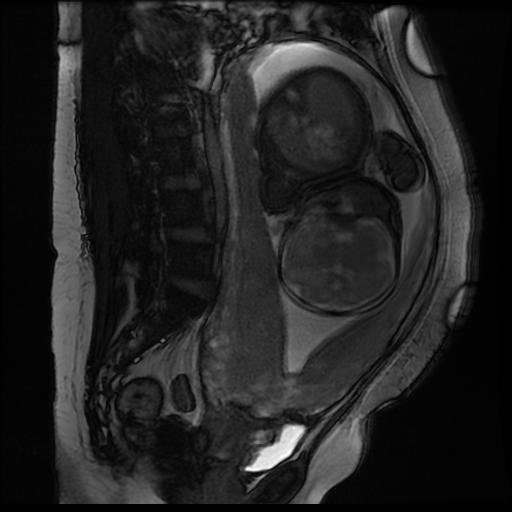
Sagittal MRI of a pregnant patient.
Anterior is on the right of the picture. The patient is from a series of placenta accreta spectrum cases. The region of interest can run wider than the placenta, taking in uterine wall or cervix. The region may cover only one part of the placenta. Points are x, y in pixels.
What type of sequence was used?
BTFE (balanced gradient echo).
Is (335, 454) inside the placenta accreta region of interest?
No, it is outside.
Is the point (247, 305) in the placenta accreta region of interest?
Yes, it lies within the region.
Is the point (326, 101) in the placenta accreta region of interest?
No, it lies outside the region.